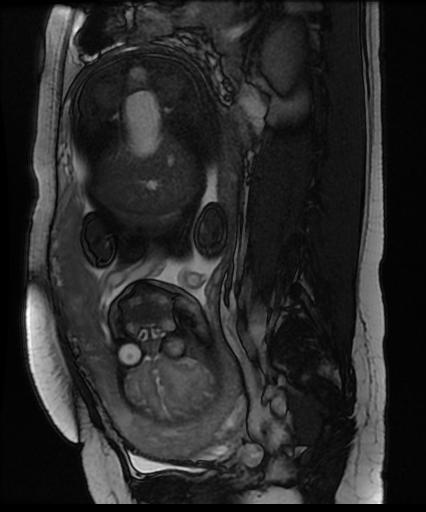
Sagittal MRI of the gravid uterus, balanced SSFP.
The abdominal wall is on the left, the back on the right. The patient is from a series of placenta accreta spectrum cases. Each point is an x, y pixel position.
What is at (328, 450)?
Gluteal muscle.
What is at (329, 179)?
Paraspinal muscle.
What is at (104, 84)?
Fetal trunk.
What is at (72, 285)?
Placenta.
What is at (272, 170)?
Iliopsoas muscle.